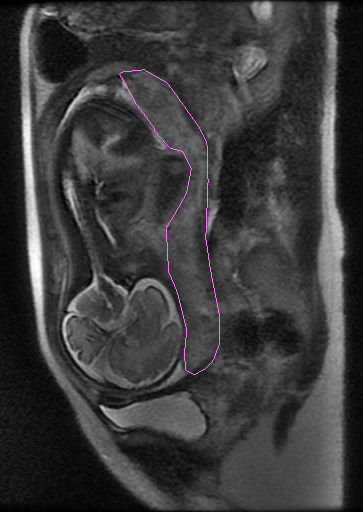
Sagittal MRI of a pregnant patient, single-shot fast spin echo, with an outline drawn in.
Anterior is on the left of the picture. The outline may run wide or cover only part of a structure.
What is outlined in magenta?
The region of interest for placenta accreta. It spans about 60% of the picture's height. It takes up about 5% of the picture's area.